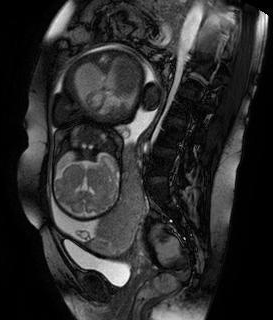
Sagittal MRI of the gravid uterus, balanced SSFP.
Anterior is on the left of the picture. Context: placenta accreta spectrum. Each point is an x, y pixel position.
Fetal trunk: (127, 77) and (89, 81).
Fetal limb: (154, 95).
Amniotic fluid: (138, 126).
Maternal vertebral body: (172, 135).
Fetal brain: (90, 210).
Placenta: (120, 229).